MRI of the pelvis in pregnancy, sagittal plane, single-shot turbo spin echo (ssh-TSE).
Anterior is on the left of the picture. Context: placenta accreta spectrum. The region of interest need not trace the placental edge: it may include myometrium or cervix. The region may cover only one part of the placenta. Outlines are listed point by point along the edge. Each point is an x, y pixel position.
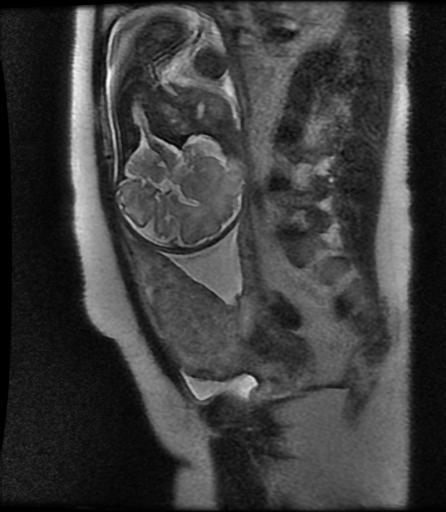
{"placenta accreta region of interest": "outline 248,210 267,311 277,327 305,344 302,363 293,374 277,377 246,370 218,379 183,371 145,298 128,240 235,306 242,287 239,236"}
The region takes up about 6% of the picture's area. From top to bottom the region covers roughly 35% of the picture.